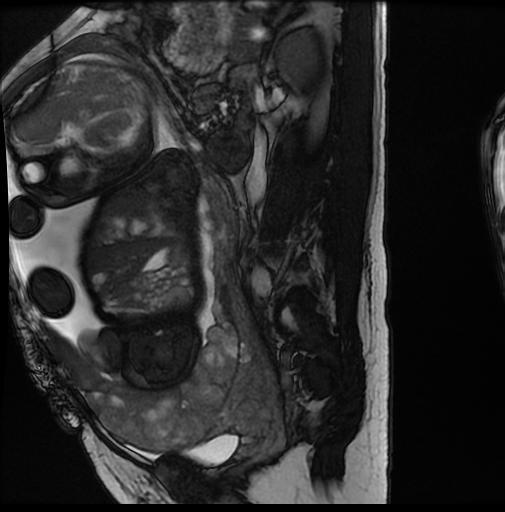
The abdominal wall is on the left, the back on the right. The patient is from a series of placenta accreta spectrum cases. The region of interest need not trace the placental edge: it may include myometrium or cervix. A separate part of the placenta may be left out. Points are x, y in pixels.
Sagittal MRI of a pregnant patient, balanced SSFP.
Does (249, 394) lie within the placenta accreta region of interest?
Yes, it is inside.
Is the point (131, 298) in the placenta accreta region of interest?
No.